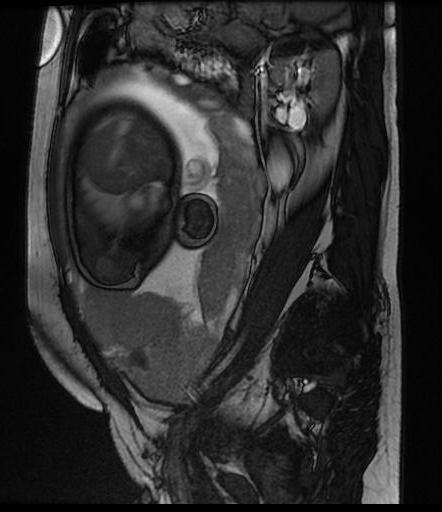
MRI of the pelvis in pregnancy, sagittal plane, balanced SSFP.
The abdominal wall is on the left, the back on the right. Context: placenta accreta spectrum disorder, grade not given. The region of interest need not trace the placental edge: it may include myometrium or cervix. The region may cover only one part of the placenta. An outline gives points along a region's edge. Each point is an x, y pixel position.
- The placental region of interest spans about 60% of the picture's height.
Placental region of interest: outline 204,102 231,114 247,134 260,167 263,204 250,271 232,321 203,387 183,405 148,398 96,347 72,282 109,293 148,294 176,303 184,318 203,322 204,250 218,236 223,205 218,180 221,148.